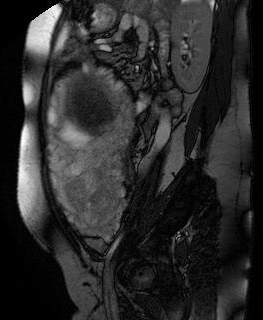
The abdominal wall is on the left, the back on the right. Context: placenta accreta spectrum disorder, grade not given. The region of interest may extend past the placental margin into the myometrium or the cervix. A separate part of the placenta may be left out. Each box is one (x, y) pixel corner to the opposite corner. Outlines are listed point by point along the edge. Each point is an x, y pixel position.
Sagittal MRI of a pregnant patient, BTFE (balanced gradient echo), slices from one side toward the other.
Image 1: region of interest for placenta accreta, outline 126,88 134,107 131,138 123,160 126,199 116,235 106,239 81,233 57,201 49,180 47,128 68,148 81,148 101,139 117,118 120,96.
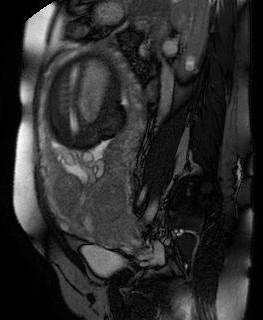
Image 2: region of interest, outline 130,71 138,81 146,119 131,194 131,209 140,234 135,248 127,252 83,240 60,227 48,203 41,154 83,186 94,183 104,169 107,146 123,134 130,119.
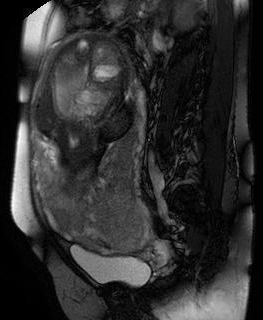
Image 3: region of interest, outline 141,125 141,201 152,220 153,252 145,260 131,254 101,254 64,239 48,225 38,196 32,133 55,170 60,189 80,203 92,204 102,201 106,193 107,155.
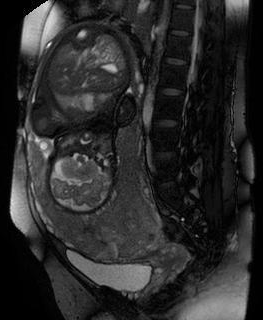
Image 4: region of interest, outline 139,118 145,169 164,236 181,245 178,261 166,269 136,261 102,263 66,246 46,230 35,206 29,175 27,135 42,161 46,199 66,214 94,214 108,205 115,193 118,133.
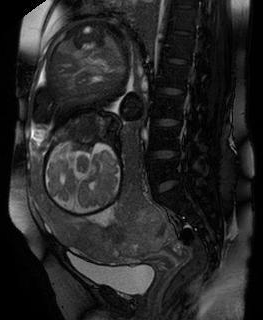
Image 5: region of interest, outline 135,124 140,125 149,193 154,203 164,208 187,249 182,261 167,268 155,269 143,261 105,265 78,257 51,234 30,194 27,154 32,140 39,159 41,189 55,207 92,224 111,224 123,186 123,130.
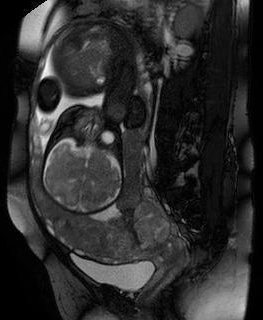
Image 6: region of interest, outline 141,129 148,129 143,153 147,178 171,224 170,233 183,240 190,254 186,266 177,273 147,259 105,264 81,256 48,228 33,204 29,166 30,156 36,151 42,192 55,206 102,224 117,219 121,213 117,203 126,175 125,133.
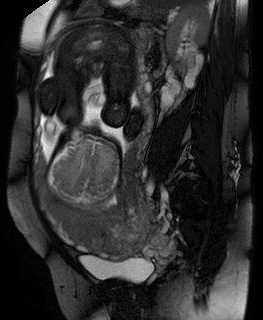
Image 7: region of interest, outline 144,140 148,142 141,180 146,200 152,201 159,237 152,261 142,256 109,260 68,246 39,206 32,165 35,144 42,153 44,185 51,198 68,209 91,214 115,203 128,153.
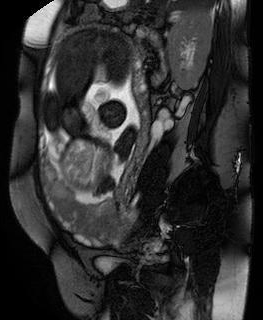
Image 8: region of interest, outline 43,153 48,158 49,165 55,169 58,180 67,187 77,202 100,204 106,202 120,185 128,187 127,208 132,216 118,246 113,243 93,246 80,241 64,226 53,212 45,194.
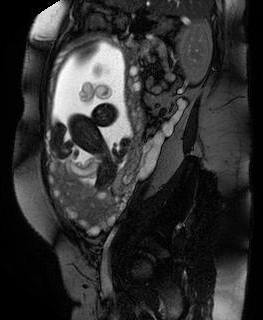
Image 9: region of interest, outline 55,164 59,164 80,182 100,191 108,190 124,169 134,169 134,184 126,198 124,209 103,233 87,235 82,227 61,211 50,193 47,181 50,168.
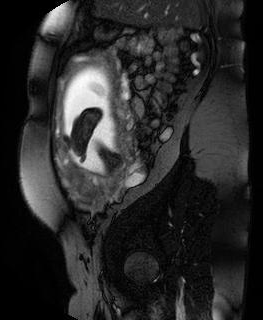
Image 10: region of interest, box (58, 160) to (124, 210).